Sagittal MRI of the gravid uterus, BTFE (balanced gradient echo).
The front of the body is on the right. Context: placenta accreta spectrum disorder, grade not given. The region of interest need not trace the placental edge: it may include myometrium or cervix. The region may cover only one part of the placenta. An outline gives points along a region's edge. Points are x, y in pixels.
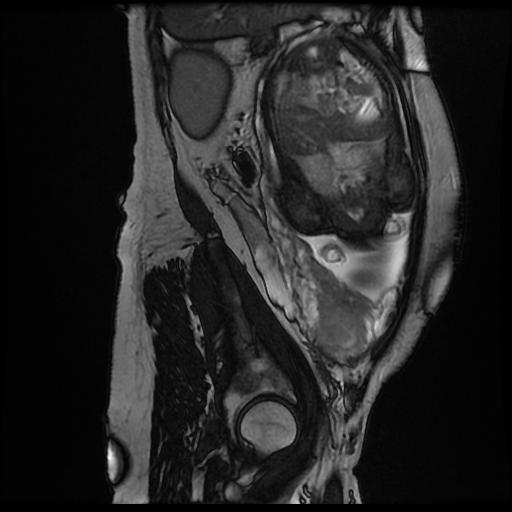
The placental region of interest takes up about 2% of the picture's area.
Position of the placental region of interest: outline (272, 218) (286, 280) (313, 336) (329, 353) (358, 353) (386, 320) (383, 309) (343, 288).